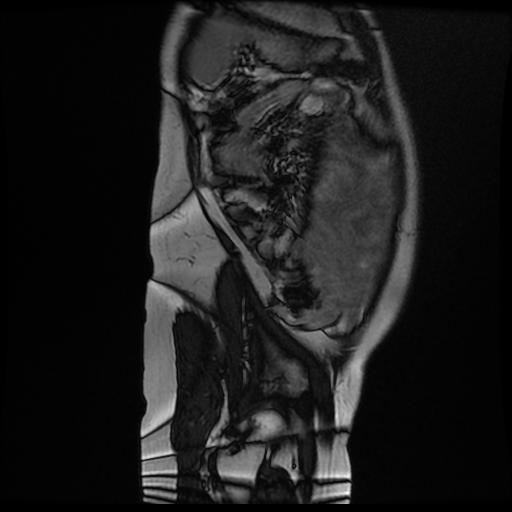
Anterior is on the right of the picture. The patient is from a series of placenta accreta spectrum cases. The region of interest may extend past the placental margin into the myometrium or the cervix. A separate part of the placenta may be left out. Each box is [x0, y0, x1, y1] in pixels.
Placental MRI, sagittal, balanced steady-state free precession.
{"region of interest for placenta accreta": "box [304, 146, 390, 331]"}
From top to bottom the region covers roughly 35% of the picture.